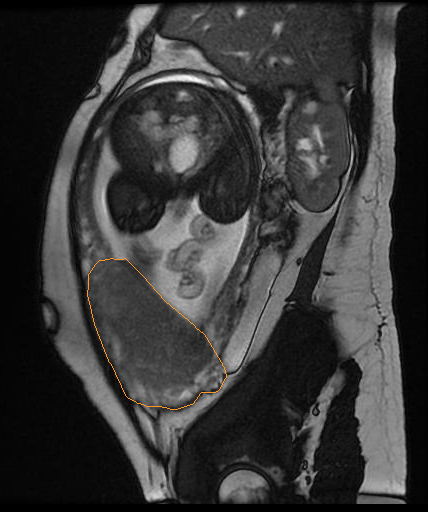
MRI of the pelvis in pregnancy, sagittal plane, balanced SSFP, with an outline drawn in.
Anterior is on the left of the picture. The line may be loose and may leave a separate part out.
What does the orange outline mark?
The placental region of interest. It takes up about 5% of the picture's area. From top to bottom the region covers roughly 30% of the picture.